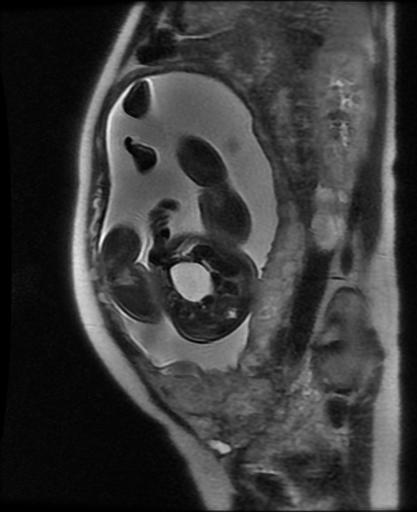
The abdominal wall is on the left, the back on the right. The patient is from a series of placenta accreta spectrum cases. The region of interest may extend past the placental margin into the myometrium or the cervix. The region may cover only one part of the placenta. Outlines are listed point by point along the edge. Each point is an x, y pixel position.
Sagittal MRI of a pregnant patient, single-shot fast spin echo.
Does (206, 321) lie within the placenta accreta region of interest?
No, it is outside.
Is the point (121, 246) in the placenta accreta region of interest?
No.
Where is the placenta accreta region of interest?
Placenta accreta region of interest: outline 254,120 265,123 297,199 301,223 300,264 293,295 272,337 269,355 281,382 279,401 253,434 216,441 195,431 163,398 146,374 151,365 160,369 192,364 203,371 229,376 244,370 251,314 267,270 277,222 271,162 256,133.